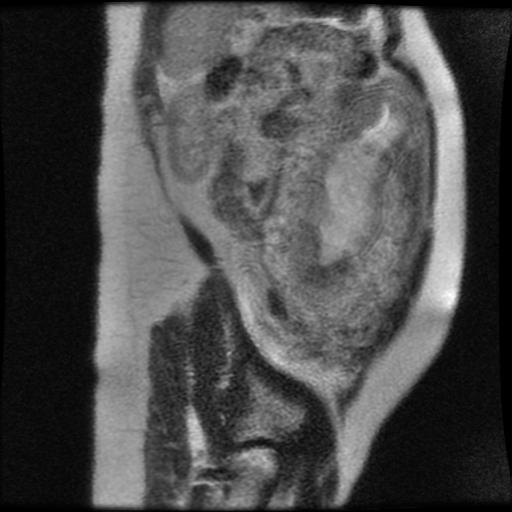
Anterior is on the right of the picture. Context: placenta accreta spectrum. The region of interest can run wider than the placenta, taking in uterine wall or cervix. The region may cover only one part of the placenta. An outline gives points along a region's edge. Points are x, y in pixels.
Sagittal MRI of the gravid uterus, single-shot fast spin echo, slices from one side toward the other.
Image 1: placenta accreta region of interest, outline 344,92 316,109 296,139 267,227 266,259 282,293 292,341 298,350 321,362 356,356 385,325 416,253 419,186 411,141 388,177 380,236 371,256 343,280 327,286 306,277 322,207 323,170.
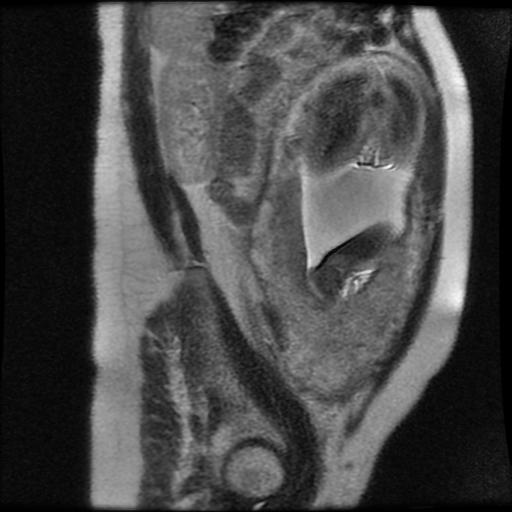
Image 2: region of interest, outline 287,118 279,119 247,257 273,309 287,368 307,388 334,397 357,387 395,352 418,309 426,239 414,228 354,298 334,306 317,302 309,292 297,148.
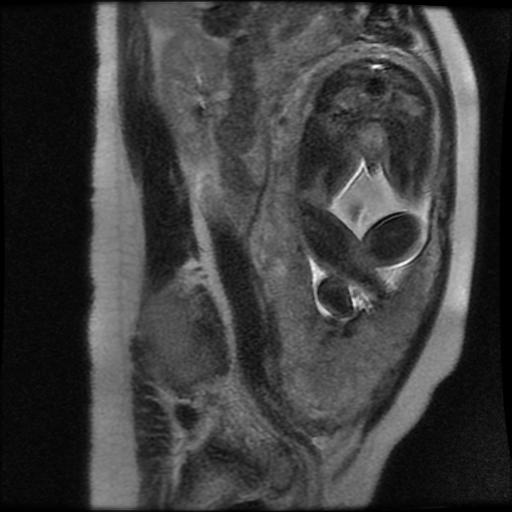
Image 3: region of interest, outline 348,51 291,77 274,116 267,176 248,236 269,325 264,375 270,397 292,425 316,430 353,420 390,382 437,290 442,255 438,233 354,328 326,323 315,310 295,232 294,154 317,84.
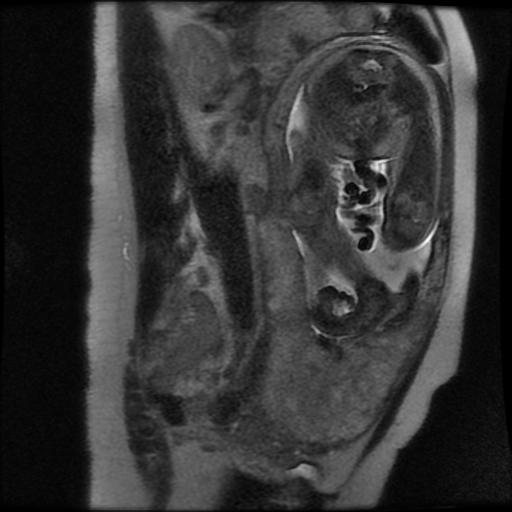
Image 4: region of interest, outline 279,145 269,151 269,182 258,229 266,355 254,392 238,405 235,428 240,446 271,457 296,459 365,432 415,352 431,317 445,254 438,233 429,255 420,309 394,335 331,342 314,334 308,325 301,259 285,210 289,162 285,148.
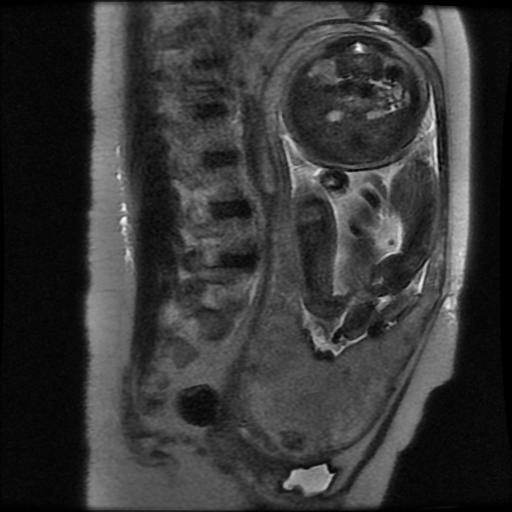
Image 5: region of interest, outline 279,165 266,288 232,390 229,425 218,435 221,447 258,468 348,447 370,426 418,344 440,279 440,256 425,293 400,324 317,361 308,349 288,185.
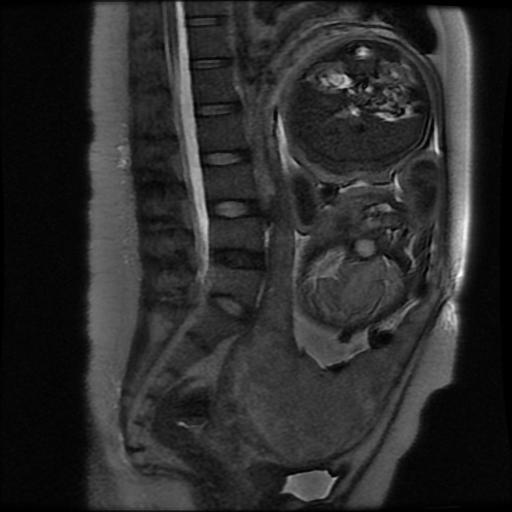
Image 6: region of interest, outline 283,188 275,192 257,322 223,365 202,439 220,467 302,467 351,450 384,406 438,299 438,286 411,311 394,340 334,372 298,354 291,340 293,243.
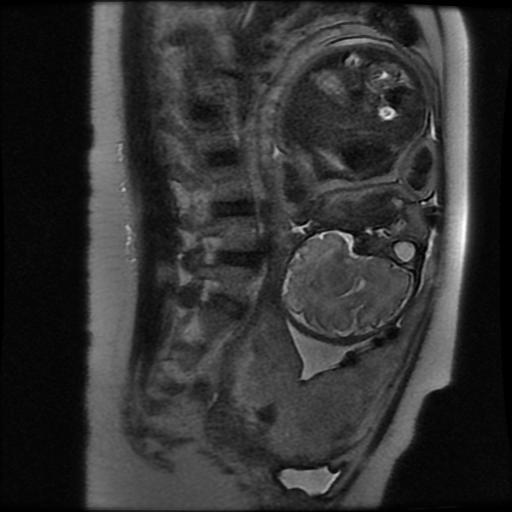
Image 7: region of interest, outline 277,210 265,281 243,335 226,347 226,372 207,432 216,450 236,460 316,462 362,439 376,418 412,344 429,284 395,339 304,385 280,318 277,280 289,225.
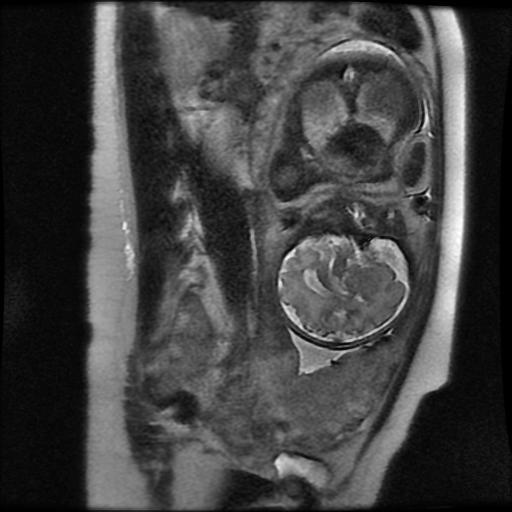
Image 8: region of interest, outline 261,192 252,202 257,217 254,240 261,271 261,301 244,380 232,398 231,416 244,432 309,446 337,445 366,427 377,408 408,340 413,301 396,332 343,356 332,366 295,377 295,354 271,301 270,270 281,242 280,220 272,198.
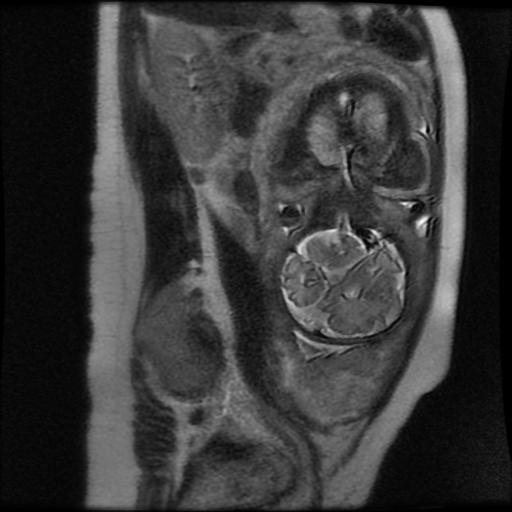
Image 9: region of interest, outline 273,215 261,250 270,382 281,407 298,424 328,428 376,409 400,371 417,306 393,336 335,355 304,356 294,345 274,296 283,235.
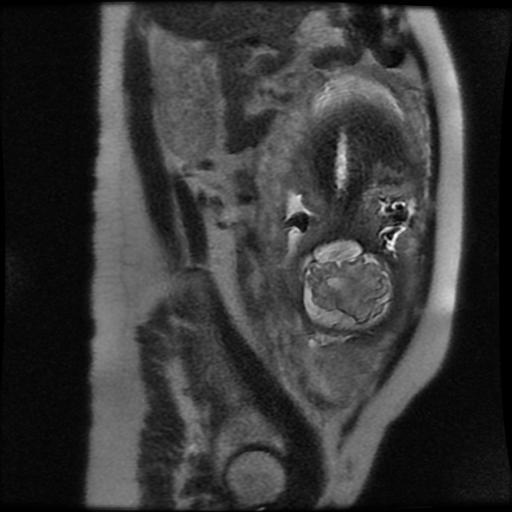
Image 10: region of interest, outline 305,94 278,120 258,154 260,260 272,341 290,383 330,411 353,400 384,367 427,259 424,228 415,220 398,242 402,269 398,299 382,332 336,347 312,347 292,322 282,264 282,202 287,172 308,113.